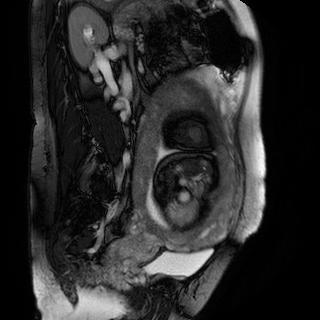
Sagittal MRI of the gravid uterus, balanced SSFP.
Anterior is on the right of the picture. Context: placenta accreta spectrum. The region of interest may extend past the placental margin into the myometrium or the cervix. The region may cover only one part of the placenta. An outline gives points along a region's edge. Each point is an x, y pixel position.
{"placental region of interest": "outline 183,78 169,80 160,87 143,114 133,181 134,220 129,231 117,243 120,261 129,266 141,265 164,247 180,251 214,247 230,228 237,202 238,170 235,151 224,139 216,140 220,155 221,194 214,213 203,224 188,231 161,229 145,209 163,115 173,108 207,106 211,99 203,86"}
The region spans about 60% of the picture's height. It fills about 8% of the picture.